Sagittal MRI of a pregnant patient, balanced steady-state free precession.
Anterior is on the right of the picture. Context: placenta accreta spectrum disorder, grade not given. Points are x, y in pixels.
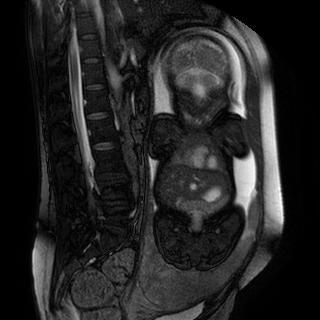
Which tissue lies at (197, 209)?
Fetal trunk.
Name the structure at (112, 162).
Maternal vertebral body.
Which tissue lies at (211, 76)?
Fetal brain.
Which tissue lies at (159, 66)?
Amniotic fluid.
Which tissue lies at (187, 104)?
Fetal face or neck.